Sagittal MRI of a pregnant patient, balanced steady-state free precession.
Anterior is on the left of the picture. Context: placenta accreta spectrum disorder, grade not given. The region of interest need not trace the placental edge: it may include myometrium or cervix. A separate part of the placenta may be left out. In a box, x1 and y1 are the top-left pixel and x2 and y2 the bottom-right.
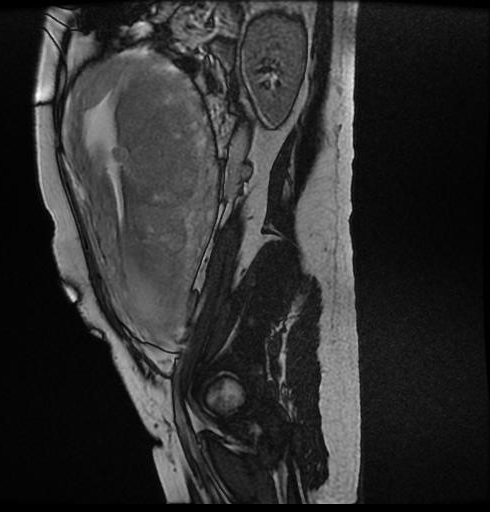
Position of the placental region of interest: box x1=61 y1=55 x2=219 y2=352.
The region takes up about 12% of the picture's area.